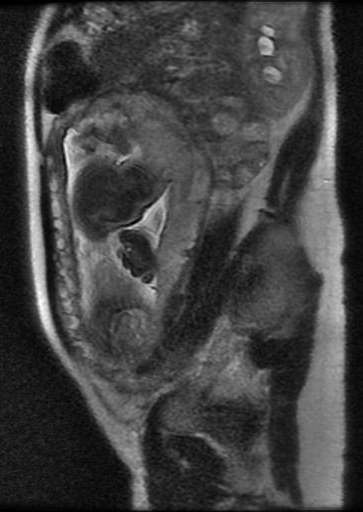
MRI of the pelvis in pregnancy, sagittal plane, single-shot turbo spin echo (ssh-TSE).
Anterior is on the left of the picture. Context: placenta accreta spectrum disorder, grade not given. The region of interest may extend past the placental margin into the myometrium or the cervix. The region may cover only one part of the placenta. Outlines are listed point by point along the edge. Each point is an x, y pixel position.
Position of the region of interest for placenta accreta: outline 109,90 147,91 178,104 212,177 184,274 167,300 157,305 157,262 170,204 170,181 141,153 120,109 79,117 94,98.
- The region is at most about 25% as thick as it is long.
- It fills about 5% of the picture.